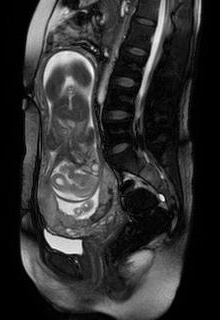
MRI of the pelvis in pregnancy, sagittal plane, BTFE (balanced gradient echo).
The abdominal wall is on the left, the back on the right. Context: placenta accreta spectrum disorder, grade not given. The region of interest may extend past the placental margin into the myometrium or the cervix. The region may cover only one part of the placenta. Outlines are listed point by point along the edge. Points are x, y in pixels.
The placenta accreta region of interest spans about 30% of the picture's height.
Placenta accreta region of interest: outline 98,149 116,178 119,204 125,219 109,241 100,246 92,246 81,238 64,236 48,227 41,216 38,185 44,151 49,161 46,183 53,193 57,209 70,216 73,221 91,217 99,205 101,168.